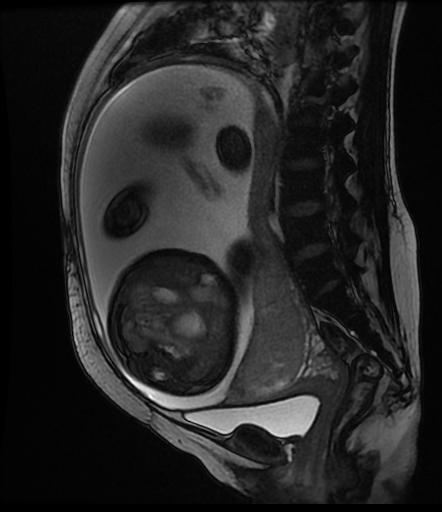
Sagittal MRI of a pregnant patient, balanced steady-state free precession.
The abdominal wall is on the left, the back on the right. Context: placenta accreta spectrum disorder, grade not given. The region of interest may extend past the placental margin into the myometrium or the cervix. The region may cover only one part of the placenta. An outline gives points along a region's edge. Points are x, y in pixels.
Placenta accreta region of interest: outline 257,83 266,85 275,102 281,131 266,207 267,227 320,337 347,367 344,392 332,403 301,394 225,404 252,340 255,286 265,258 249,214 257,157.
At its thickest the region measures about 25% of its long extent. From top to bottom the region covers roughly 65% of the picture.